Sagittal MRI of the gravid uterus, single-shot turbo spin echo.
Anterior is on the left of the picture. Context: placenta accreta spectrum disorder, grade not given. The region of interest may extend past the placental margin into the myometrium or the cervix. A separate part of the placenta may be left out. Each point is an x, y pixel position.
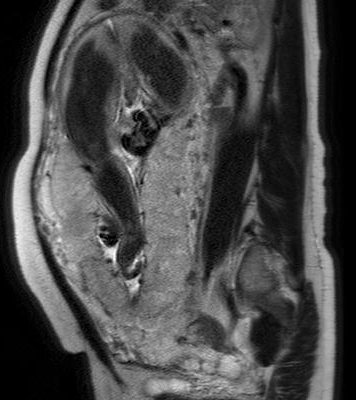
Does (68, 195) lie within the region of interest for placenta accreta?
Yes, it lies within the region.
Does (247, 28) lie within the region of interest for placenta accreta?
No, it is outside.
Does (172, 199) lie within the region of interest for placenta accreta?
Yes, it is inside.